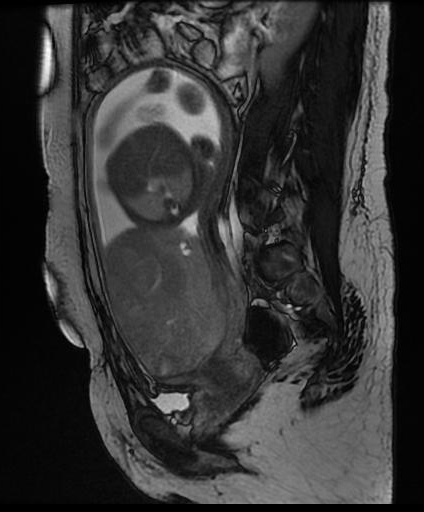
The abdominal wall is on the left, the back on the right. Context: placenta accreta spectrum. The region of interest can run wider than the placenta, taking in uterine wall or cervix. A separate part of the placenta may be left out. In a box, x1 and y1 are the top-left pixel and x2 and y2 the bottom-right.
MRI of the pelvis in pregnancy, sagittal plane, BTFE (balanced gradient echo).
Position of the placenta accreta region of interest: box x1=96 y1=217 x2=258 y2=408.
The region takes up about 9% of the picture's area. It spans about 35% of the picture's height.